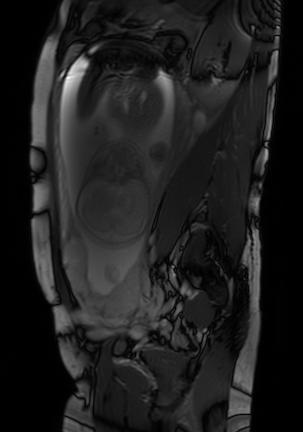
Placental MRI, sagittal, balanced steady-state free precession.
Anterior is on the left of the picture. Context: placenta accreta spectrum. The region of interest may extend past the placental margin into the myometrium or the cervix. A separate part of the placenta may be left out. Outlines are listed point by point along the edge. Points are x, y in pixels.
The placental region of interest is at most about 30% as thick as it is long.
Placental region of interest: outline 71,215 84,244 86,283 91,296 102,297 109,294 137,264 143,266 147,280 147,299 141,312 122,327 108,326 99,319 88,317 71,289 62,254 62,245 69,234.